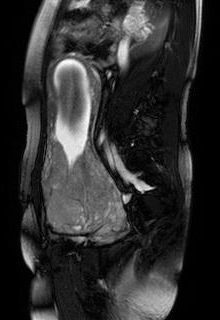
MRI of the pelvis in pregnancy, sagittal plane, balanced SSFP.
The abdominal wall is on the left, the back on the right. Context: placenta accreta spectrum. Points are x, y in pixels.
Maternal bowel: (73, 25).
Iliopsoas muscle: (119, 118).
Amniotic fluid: (73, 139).
Placenta: (68, 208).
Hip or thigh muscle: (69, 284) and (96, 300).
Subcutaneous fat: (129, 295).